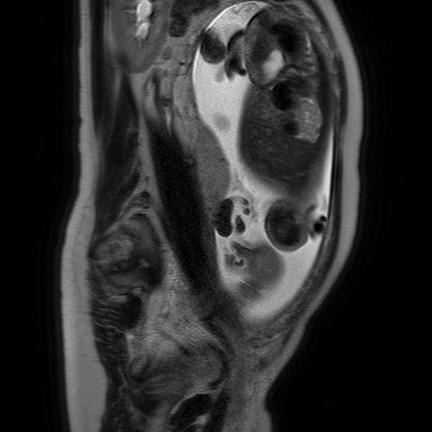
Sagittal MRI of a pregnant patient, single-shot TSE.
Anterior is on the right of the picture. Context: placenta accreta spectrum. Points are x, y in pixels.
Position of the fetal trunk: (282, 93).
Position of the placenta: (192, 138) and (209, 190).
Position of the iliopsoas muscle: (165, 153).
Position of the paraspinal muscle: (118, 181).
Position of the fetal limb: (287, 233).
Position of the gluteal muscle: (112, 351).